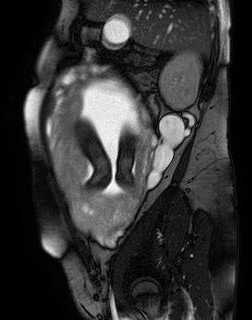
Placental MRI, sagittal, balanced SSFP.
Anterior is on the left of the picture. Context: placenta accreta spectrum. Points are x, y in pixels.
{"maternal liver": "(173, 39)", "amniotic fluid": "(109, 110)", "placenta": "(66, 119) and (100, 222)", "fetal limb": "(85, 133)", "iliopsoas muscle": "(173, 196)", "hip bone": "(145, 267)", "gluteal muscle": "(216, 286)"}